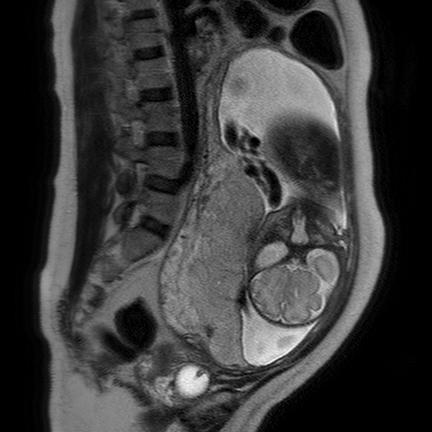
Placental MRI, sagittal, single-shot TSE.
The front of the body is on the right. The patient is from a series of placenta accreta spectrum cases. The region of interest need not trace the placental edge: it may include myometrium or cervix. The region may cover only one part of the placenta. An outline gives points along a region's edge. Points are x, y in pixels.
- The placental region of interest takes up about 8% of the picture's area.
- From top to bottom the region covers roughly 55% of the picture.
Placental region of interest: outline 216,143 204,148 186,214 163,259 161,316 203,362 239,375 248,372 239,352 242,262 262,205 237,158.